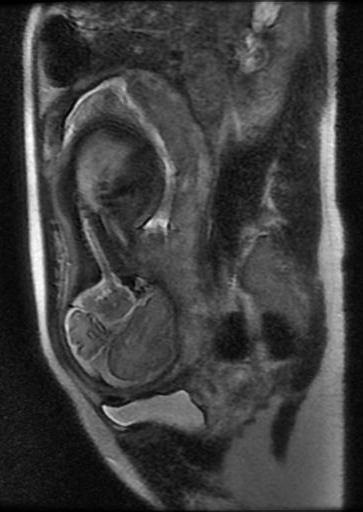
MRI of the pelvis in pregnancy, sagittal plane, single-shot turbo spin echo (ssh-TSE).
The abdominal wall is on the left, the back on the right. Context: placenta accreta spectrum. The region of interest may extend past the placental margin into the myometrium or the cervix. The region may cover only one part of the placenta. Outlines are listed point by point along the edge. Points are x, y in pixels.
- At its thickest the region of interest for placenta accreta measures about 15% of its long extent.
Position of the region of interest for placenta accreta: outline 129,69 148,69 167,76 191,103 206,140 214,182 204,224 216,302 199,366 177,387 185,338 170,273 168,240 178,189 169,148 129,91.